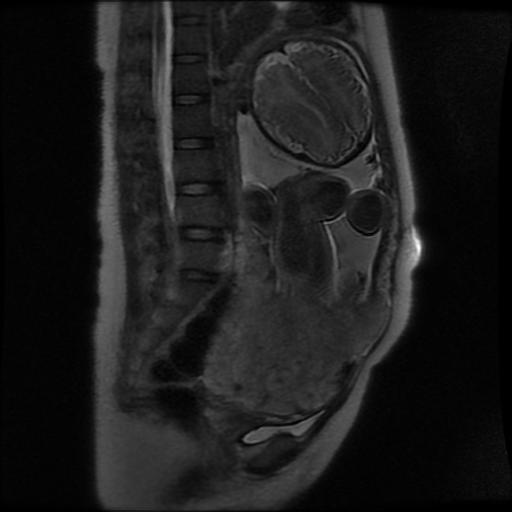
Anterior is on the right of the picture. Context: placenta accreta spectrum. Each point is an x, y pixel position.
Placental MRI, sagittal, single-shot turbo spin echo (ssh-TSE).
Fetal brain: (324, 143).
Amniotic fluid: (266, 157).
Maternal vertebral body: (197, 166).
Fetal limb: (330, 196).
Fetal trunk: (303, 252).
Placenta: (332, 350).
Rectum or sigmoid colon: (182, 405).
Subcutaneous fat: (150, 476).